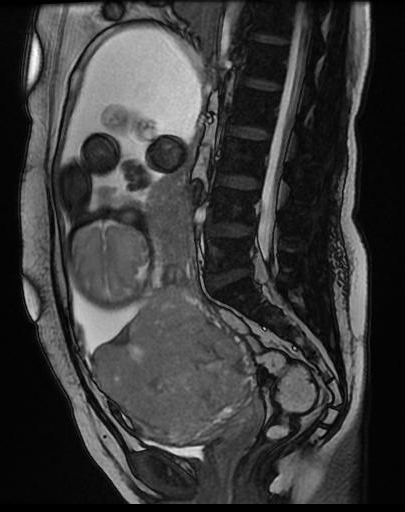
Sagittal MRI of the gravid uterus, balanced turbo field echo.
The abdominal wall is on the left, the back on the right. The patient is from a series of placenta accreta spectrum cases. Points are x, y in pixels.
Position of the amniotic fluid: (154, 77).
Position of the placenta: (174, 225) and (137, 376).
Position of the maternal vertebral body: (235, 251).
Position of the rectum or sigmoid colon: (296, 395).
Position of the pubic bone: (143, 468).